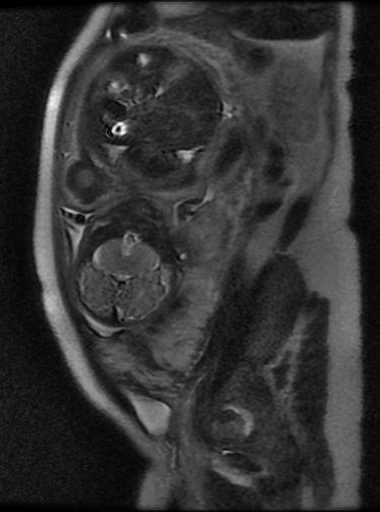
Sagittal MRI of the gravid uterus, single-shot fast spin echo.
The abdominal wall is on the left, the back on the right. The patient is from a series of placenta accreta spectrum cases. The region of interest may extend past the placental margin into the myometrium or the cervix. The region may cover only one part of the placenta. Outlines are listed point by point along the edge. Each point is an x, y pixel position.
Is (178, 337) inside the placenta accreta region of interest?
Yes, it lies within the region.
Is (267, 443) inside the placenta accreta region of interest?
No.
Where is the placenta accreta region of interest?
Placenta accreta region of interest: outline 246,175 251,182 245,216 205,348 187,391 176,403 114,378 103,369 95,337 148,326 156,320 176,293 183,271 179,234 196,213.